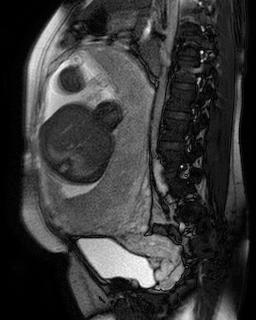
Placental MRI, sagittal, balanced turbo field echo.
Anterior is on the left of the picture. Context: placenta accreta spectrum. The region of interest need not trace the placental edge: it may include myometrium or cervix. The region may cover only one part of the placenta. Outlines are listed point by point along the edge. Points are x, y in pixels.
- The placenta accreta region of interest spans about 60% of the picture's height.
- At its thickest the region measures about 30% of its long extent.
Placenta accreta region of interest: outline 98,45 136,56 155,88 149,129 151,216 144,234 65,234 51,225 43,207 41,185 45,180 54,183 65,199 89,195 101,184 114,156 117,133 125,123 124,108 111,76 89,51 90,46.